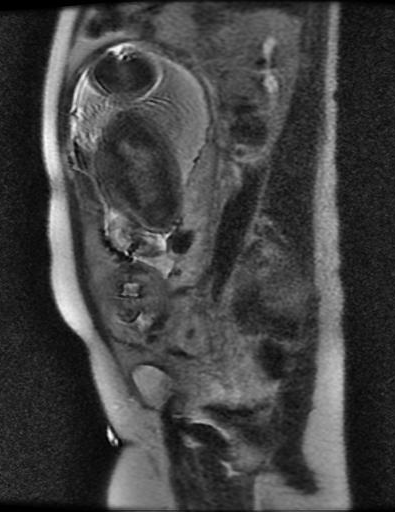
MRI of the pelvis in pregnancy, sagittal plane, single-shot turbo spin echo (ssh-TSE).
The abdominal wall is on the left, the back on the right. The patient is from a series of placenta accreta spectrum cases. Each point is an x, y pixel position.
Fetal trunk: (106, 72) and (131, 128).
Hip bone: (274, 359).
Gluteal muscle: (294, 404) and (286, 458).
Hip or thigh muscle: (217, 484).